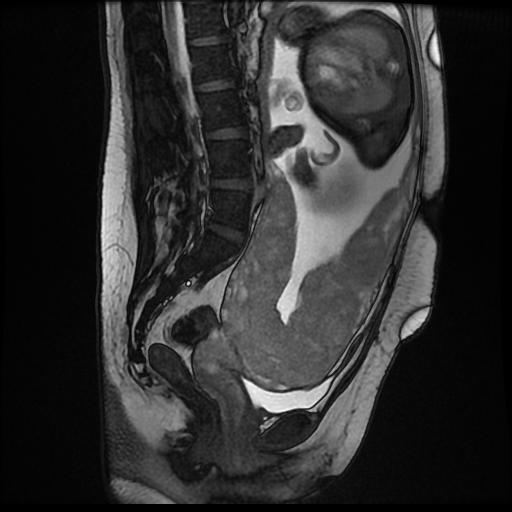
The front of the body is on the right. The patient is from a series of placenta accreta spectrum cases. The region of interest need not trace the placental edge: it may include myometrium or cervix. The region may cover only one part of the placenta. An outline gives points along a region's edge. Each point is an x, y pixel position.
Sagittal MRI of a pregnant patient, BTFE (balanced gradient echo).
From top to bottom the placental region of interest covers roughly 45% of the picture.
Placental region of interest: outline 415,156 402,183 382,197 337,262 306,277 286,326 276,298 292,257 295,200 287,181 275,175 222,301 233,359 249,380 270,389 312,387 341,356 394,255 413,194.